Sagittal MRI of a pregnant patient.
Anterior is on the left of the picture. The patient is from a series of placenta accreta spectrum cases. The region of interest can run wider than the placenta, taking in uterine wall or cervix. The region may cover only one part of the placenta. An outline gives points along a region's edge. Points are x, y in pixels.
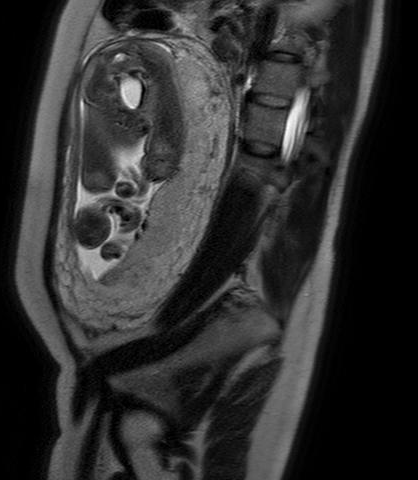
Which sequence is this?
Single-shot fast spin echo.
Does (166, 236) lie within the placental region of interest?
Yes, it lies within the region.
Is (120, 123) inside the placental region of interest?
No, it lies outside the region.
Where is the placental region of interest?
Placental region of interest: outline (176, 36) (207, 46) (226, 79) (232, 109) (228, 163) (205, 234) (158, 311) (140, 328) (101, 332) (82, 324) (72, 310) (128, 253) (158, 190) (180, 171) (190, 151).